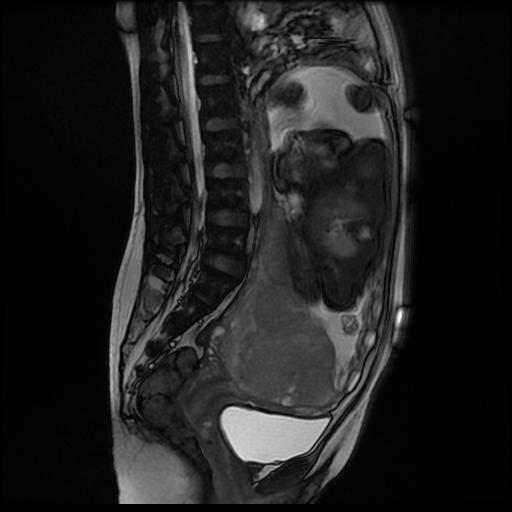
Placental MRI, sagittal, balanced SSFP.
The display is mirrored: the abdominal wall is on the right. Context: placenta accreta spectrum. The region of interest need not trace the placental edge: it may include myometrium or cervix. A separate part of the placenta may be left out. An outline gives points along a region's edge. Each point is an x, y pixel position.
Position of the placenta accreta region of interest: outline 266,199 251,269 210,333 201,365 176,395 197,426 226,402 317,416 340,399 332,386 330,337 307,317 291,288 284,220.
- At its thickest the region measures about 45% of its long extent.
- From top to bottom the region covers roughly 45% of the picture.